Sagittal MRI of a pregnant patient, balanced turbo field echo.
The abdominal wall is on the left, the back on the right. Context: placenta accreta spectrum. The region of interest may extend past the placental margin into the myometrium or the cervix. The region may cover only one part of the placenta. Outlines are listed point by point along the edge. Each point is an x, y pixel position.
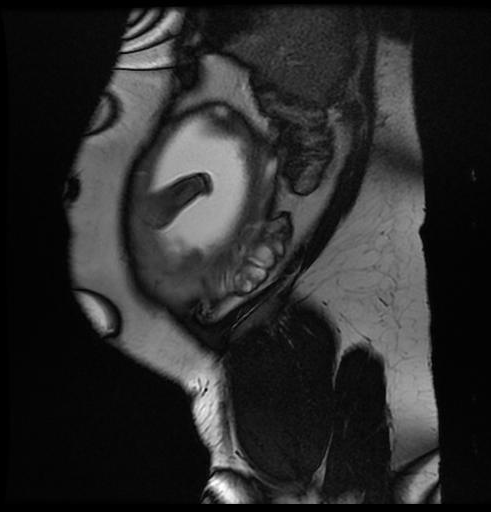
Placental region of interest: outline (183, 116) (159, 154) (151, 177) (149, 233) (157, 250) (185, 252) (199, 247) (206, 255) (234, 232) (247, 204) (249, 134) (260, 130) (277, 160) (271, 203) (257, 247) (209, 301) (172, 301) (155, 293) (133, 271) (129, 213) (135, 168) (150, 141) (166, 124).
- The region spans about 35% of the picture's height.